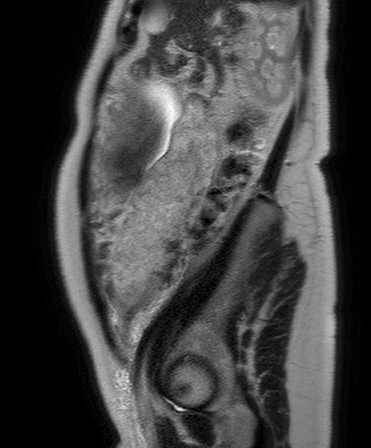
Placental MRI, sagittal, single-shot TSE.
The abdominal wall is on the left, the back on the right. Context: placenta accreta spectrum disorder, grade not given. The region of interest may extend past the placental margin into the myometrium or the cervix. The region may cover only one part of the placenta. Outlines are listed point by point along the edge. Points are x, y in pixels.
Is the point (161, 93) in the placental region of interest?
No, it is outside.
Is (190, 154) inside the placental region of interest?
Yes, it lies within the region.
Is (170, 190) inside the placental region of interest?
Yes.
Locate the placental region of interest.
Placental region of interest: outline 188,100 209,118 215,155 176,258 149,301 127,309 107,286 116,240 148,175 165,155.